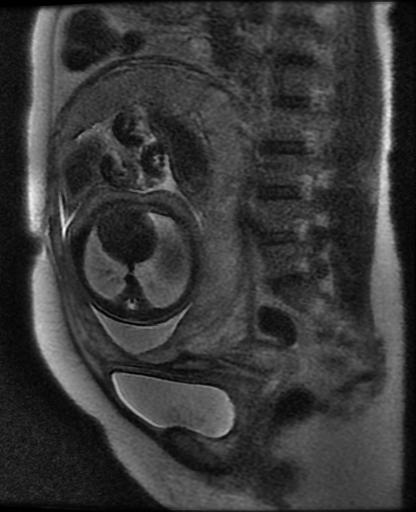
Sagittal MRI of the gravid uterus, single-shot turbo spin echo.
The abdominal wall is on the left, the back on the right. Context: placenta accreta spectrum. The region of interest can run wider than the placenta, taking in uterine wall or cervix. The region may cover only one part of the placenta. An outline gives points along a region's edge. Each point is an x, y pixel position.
Placental region of interest: outline 148,58 183,63 214,80 235,101 245,127 251,154 243,201 248,334 295,356 290,381 269,395 137,357 173,340 201,280 212,153 204,124 171,103 138,99 73,138 52,135 62,107 91,78.
Measurements: From top to bottom the region covers roughly 65% of the picture. It is at most about 20% as thick as it is long.